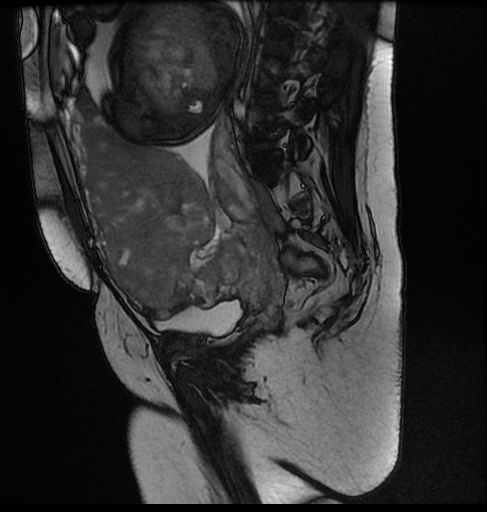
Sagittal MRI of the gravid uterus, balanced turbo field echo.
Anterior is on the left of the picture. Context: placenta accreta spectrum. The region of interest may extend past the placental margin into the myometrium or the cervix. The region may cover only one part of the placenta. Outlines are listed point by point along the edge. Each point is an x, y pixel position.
The placental region of interest takes up about 12% of the picture's area.
Position of the placental region of interest: outline 81,84 128,144 175,153 203,180 209,240 215,234 210,140 216,120 228,112 237,155 283,270 282,307 253,315 231,298 207,309 188,307 164,321 138,312 92,242 62,116.